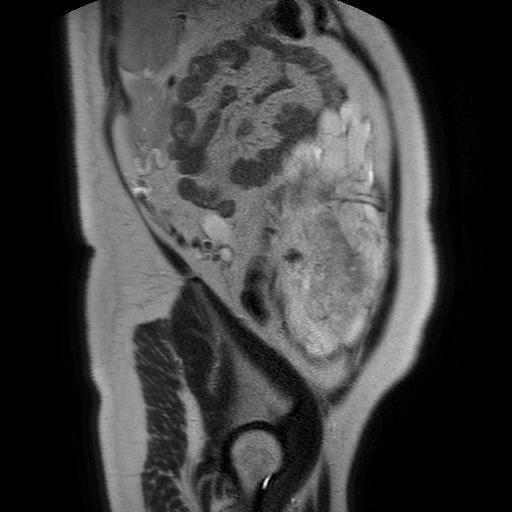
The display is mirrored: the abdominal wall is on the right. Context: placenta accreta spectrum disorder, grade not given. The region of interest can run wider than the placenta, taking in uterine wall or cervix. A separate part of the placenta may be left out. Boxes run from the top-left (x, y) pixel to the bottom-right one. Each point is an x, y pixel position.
Sagittal MRI of the gravid uterus.
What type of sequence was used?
Single-shot TSE.
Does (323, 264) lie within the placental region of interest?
Yes.
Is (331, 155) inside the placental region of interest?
No, it lies outside the region.
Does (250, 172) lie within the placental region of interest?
No, it lies outside the region.
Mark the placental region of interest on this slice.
Placental region of interest: box (268, 184) to (371, 353).